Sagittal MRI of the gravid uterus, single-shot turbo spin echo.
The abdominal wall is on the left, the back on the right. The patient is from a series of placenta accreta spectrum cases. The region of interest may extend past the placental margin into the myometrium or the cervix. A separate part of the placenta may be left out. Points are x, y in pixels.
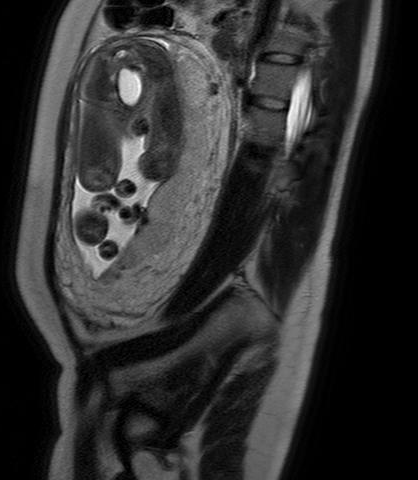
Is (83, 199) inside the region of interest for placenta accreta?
No, it is outside.
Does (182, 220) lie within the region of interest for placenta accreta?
Yes, it lies within the region.
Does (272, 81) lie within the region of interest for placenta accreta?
No.